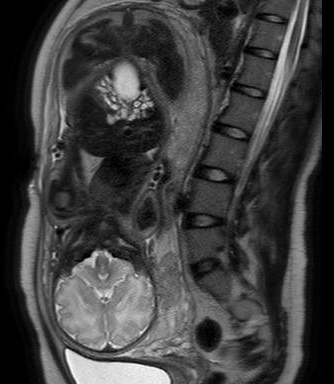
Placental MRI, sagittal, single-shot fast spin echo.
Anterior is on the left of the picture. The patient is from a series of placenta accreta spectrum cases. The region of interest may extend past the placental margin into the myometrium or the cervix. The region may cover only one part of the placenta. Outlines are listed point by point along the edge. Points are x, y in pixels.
Measurements: At its thickest the placental region of interest measures about 10% of its long extent. It fills about 8% of the picture.
Placental region of interest: outline 172,12 189,19 202,40 211,99 204,136 174,201 177,254 192,301 191,341 207,363 196,382 167,366 127,360 151,334 160,315 154,265 166,219 166,187 172,178 168,142 191,68 168,16.